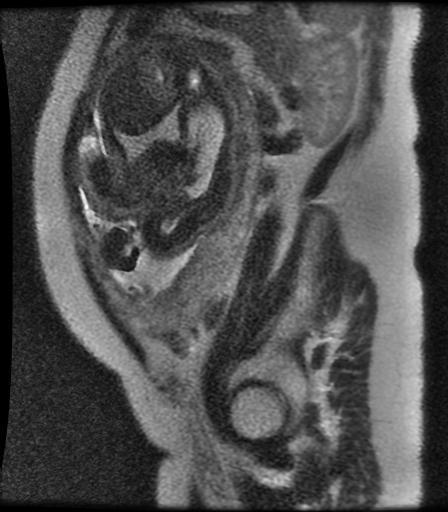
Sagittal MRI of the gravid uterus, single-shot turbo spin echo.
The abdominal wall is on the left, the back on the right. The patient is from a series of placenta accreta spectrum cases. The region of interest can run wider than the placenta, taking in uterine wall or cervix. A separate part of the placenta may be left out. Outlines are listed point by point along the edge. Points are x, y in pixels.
At its thickest the placenta accreta region of interest measures about 25% of its long extent.
Placenta accreta region of interest: outline 254,191 249,225 233,261 190,328 160,328 139,320 130,306 163,290 202,236 243,196.